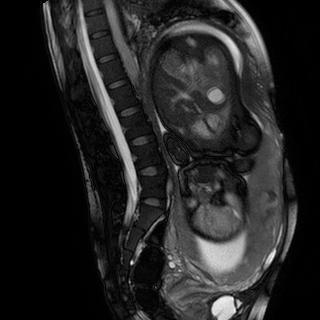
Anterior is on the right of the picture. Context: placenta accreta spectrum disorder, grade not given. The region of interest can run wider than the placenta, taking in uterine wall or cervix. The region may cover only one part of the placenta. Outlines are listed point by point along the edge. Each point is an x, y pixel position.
MRI of the pelvis in pregnancy, sagittal plane, balanced turbo field echo.
The placenta accreta region of interest takes up about 8% of the picture's area. From top to bottom the region covers roughly 55% of the picture.
{"placenta accreta region of interest": "outline 264,129 250,181 248,250 237,270 225,276 212,275 200,264 173,177 166,237 169,276 162,277 161,283 168,302 181,306 221,295 238,295 260,278 277,253 284,224 282,150"}